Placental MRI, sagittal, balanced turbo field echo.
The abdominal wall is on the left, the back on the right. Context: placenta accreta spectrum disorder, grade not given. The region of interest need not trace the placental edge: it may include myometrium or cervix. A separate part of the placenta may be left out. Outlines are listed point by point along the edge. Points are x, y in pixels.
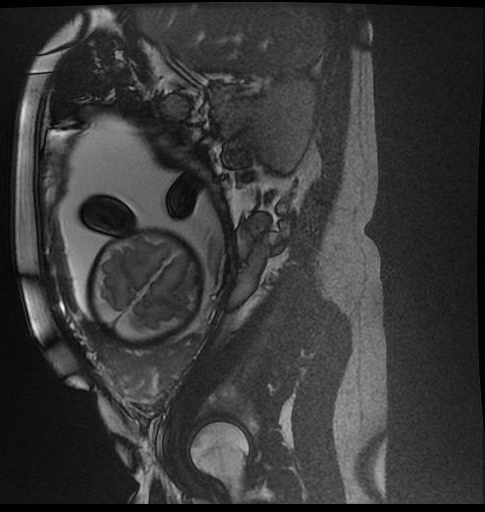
The placenta accreta region of interest fills about 3% of the picture.
Placenta accreta region of interest: outline 81,312 95,333 120,352 148,356 180,343 191,333 203,335 186,370 154,416 136,417 126,410 90,369 67,325 67,317.